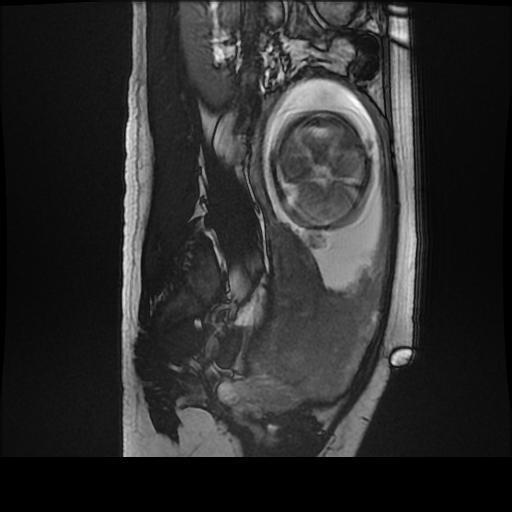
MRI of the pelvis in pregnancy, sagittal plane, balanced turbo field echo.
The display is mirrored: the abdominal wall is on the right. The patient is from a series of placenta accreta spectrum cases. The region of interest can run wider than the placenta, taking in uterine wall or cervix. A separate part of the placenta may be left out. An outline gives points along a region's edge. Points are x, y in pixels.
- The placenta accreta region of interest takes up about 6% of the picture's area.
Placenta accreta region of interest: outline (270, 222) (265, 314) (244, 375) (265, 379) (296, 401) (327, 404) (349, 392) (377, 324) (381, 228) (371, 264) (343, 290) (326, 291) (303, 243).